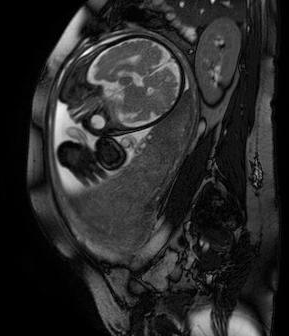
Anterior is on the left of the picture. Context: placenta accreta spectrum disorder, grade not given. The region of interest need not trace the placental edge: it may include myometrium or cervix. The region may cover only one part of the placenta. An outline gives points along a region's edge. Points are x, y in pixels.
MRI of the pelvis in pregnancy, sagittal plane, balanced SSFP.
The region of interest for placenta accreta is at most about 40% as thick as it is long.
Region of interest for placenta accreta: outline (192, 89) (197, 89) (196, 124) (149, 233) (136, 253) (132, 255) (90, 241) (70, 219) (62, 197) (89, 190) (115, 175) (133, 159) (141, 142) (175, 110) (182, 97).